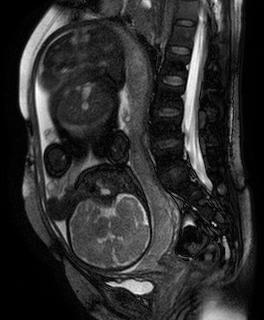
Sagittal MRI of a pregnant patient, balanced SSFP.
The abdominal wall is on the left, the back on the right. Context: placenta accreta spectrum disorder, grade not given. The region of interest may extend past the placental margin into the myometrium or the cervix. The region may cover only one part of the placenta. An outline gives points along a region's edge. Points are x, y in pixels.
The placenta accreta region of interest takes up about 7% of the picture's area. It is at most about 15% as thick as it is long.
Position of the placenta accreta region of interest: outline 115,22 143,44 153,66 151,92 140,139 150,155 159,179 178,209 180,225 173,253 187,262 186,271 180,281 155,281 134,275 135,269 153,246 155,228 150,202 131,161 129,55 126,41.